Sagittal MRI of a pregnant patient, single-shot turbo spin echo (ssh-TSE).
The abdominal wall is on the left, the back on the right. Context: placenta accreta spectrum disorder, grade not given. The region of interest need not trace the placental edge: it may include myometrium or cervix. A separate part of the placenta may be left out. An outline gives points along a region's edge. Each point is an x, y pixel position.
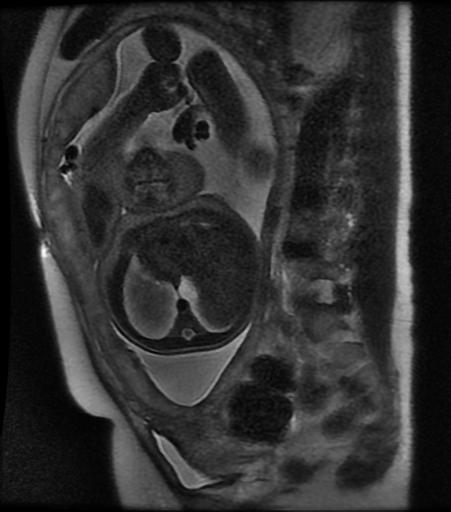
Region of interest for placenta accreta: outline 112,42 113,86 66,146 58,169 73,204 75,226 106,318 151,381 178,407 195,406 226,386 218,404 223,429 221,449 216,456 202,463 188,458 173,442 152,428 104,367 79,295 41,206 39,159 49,110 67,78 91,49 96,44.
The region fills about 7% of the picture.